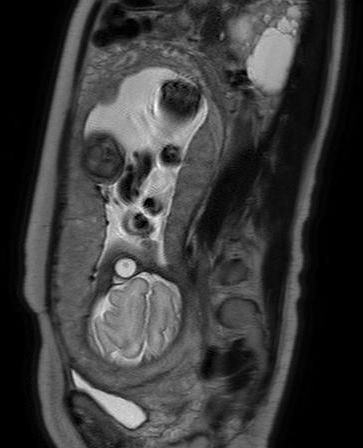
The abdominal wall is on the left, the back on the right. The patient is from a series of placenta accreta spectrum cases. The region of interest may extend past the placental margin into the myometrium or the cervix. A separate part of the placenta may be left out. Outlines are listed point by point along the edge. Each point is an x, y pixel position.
Placental MRI, sagittal, single-shot TSE.
The region of interest for placenta accreta fills about 10% of the picture.
Position of the region of interest for placenta accreta: outline 95,80 82,112 80,164 95,184 102,203 102,236 93,264 86,313 87,347 100,364 123,370 152,366 178,343 188,310 183,285 167,249 173,203 182,166 214,110 219,126 218,155 186,224 185,250 197,320 195,376 173,399 141,402 91,384 71,361 60,334 54,303 55,255 67,146 77,98.